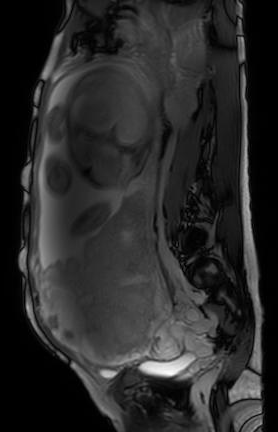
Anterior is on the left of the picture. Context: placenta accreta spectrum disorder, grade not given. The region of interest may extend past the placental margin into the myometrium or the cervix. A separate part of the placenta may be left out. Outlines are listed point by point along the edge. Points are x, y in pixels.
MRI of the pelvis in pregnancy, sagittal plane.
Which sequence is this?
Balanced SSFP.
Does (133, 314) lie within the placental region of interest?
Yes, it lies within the region.
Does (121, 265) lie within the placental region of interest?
Yes, it lies within the region.
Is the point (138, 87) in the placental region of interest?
No, it is outside.
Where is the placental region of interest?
Placental region of interest: outline 144,187 156,188 154,233 173,309 189,308 201,315 198,352 123,368 94,366 44,326 31,279 59,261 64,265 70,258 82,259 125,197.